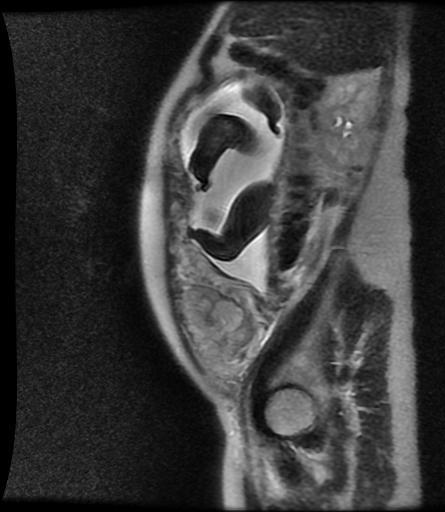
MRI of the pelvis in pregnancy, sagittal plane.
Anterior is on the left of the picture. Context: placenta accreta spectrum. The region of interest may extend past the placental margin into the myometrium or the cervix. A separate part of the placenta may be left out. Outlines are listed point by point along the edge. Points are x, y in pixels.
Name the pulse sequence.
Single-shot TSE.
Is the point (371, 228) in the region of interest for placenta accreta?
No, it lies outside the region.
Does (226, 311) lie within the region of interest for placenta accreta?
Yes.
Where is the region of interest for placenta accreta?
Region of interest for placenta accreta: outline (176, 198) (194, 241) (220, 275) (257, 288) (267, 304) (277, 307) (251, 356) (237, 370) (222, 370) (197, 359) (183, 329) (176, 308) (172, 254).